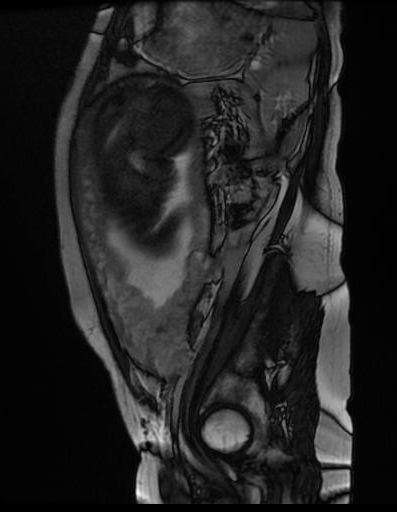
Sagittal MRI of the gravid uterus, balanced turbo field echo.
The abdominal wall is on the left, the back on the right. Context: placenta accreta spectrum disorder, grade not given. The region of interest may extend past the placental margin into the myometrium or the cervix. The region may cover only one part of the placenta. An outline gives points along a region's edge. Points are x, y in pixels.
From top to bottom the region of interest for placenta accreta covers roughly 45% of the picture. It fills about 5% of the picture.
Position of the region of interest for placenta accreta: outline 199,154 207,197 210,265 190,313 191,349 186,366 166,378 151,373 131,357 117,336 92,254 100,231 102,241 120,258 128,259 124,279 154,306 164,304 187,274 198,235 191,173.